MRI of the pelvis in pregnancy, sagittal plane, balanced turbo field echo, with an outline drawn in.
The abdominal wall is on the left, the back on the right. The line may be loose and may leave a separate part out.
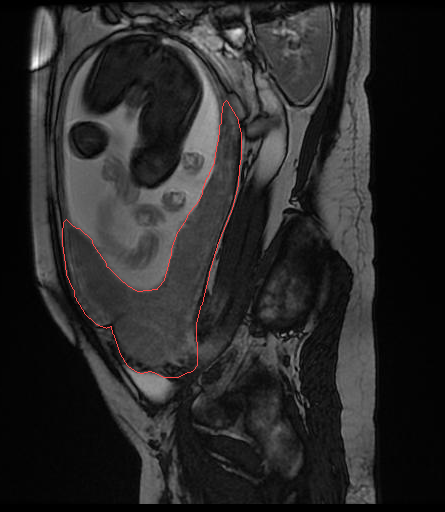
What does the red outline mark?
The placental region of interest. It fills about 7% of the picture. It spans about 55% of the picture's height.